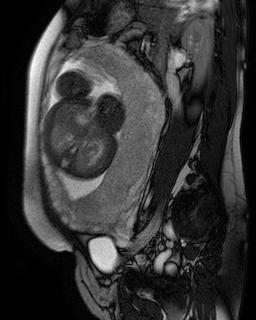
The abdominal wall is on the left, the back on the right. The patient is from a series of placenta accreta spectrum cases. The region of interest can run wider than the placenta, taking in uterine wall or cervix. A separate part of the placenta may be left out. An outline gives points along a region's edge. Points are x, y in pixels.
Sagittal MRI of the gravid uterus, BTFE (balanced gradient echo).
At its thickest the placental region of interest measures about 20% of its long extent. It takes up about 10% of the picture's area.
Position of the placental region of interest: outline (99, 43) (121, 47) (152, 73) (165, 97) (166, 119) (141, 195) (111, 227) (100, 234) (85, 234) (63, 222) (51, 205) (93, 193) (120, 150) (127, 123) (126, 100) (116, 78) (80, 51).